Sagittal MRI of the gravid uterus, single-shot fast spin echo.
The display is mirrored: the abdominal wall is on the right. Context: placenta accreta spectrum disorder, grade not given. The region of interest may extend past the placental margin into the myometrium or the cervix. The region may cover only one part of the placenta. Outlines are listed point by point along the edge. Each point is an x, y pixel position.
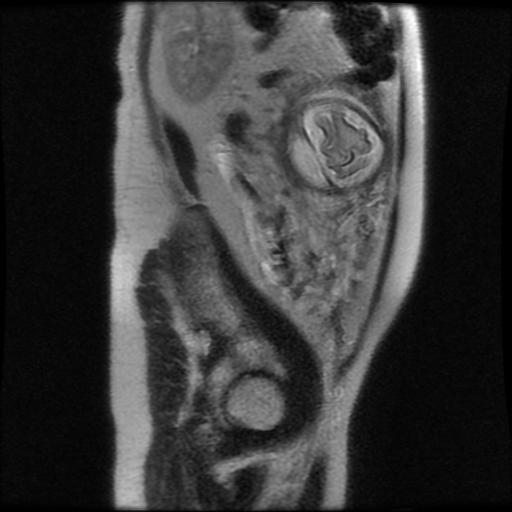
Position of the placenta accreta region of interest: outline 254,140 242,162 268,208 270,256 280,279 311,315 341,312 368,260 389,176 341,205 298,191.
The region spans about 35% of the picture's height.